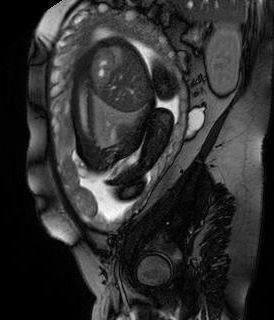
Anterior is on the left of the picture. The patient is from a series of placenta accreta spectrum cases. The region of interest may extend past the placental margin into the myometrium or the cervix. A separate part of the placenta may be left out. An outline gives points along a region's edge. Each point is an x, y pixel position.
Placental MRI, sagittal.
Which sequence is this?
BTFE (balanced gradient echo).
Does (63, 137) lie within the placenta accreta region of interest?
Yes.
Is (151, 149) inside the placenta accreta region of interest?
No.
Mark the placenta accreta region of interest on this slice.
Placenta accreta region of interest: outline (67, 113) (72, 129) (71, 159) (78, 183) (94, 200) (96, 212) (103, 215) (106, 222) (116, 217) (118, 219) (118, 225) (109, 230) (93, 226) (85, 220) (69, 198) (57, 169) (54, 137) (59, 118).